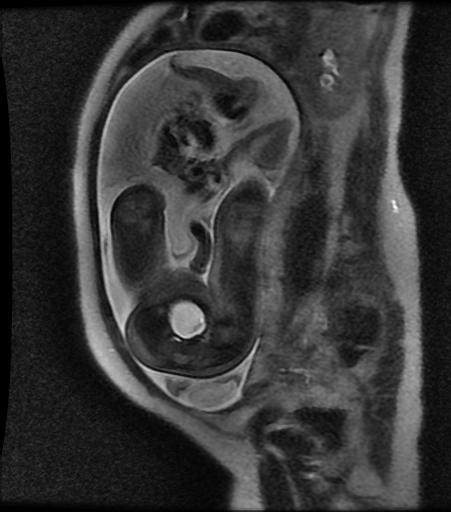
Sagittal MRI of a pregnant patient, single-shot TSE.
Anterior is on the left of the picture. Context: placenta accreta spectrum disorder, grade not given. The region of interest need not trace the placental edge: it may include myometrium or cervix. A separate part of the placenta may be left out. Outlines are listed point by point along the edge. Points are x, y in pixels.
- From top to bottom the placental region of interest covers roughly 50% of the picture.
- It fills about 2% of the picture.
Position of the placental region of interest: outline 305,127 295,203 284,230 277,359 265,384 248,389 247,381 265,319 262,232 272,201 290,171.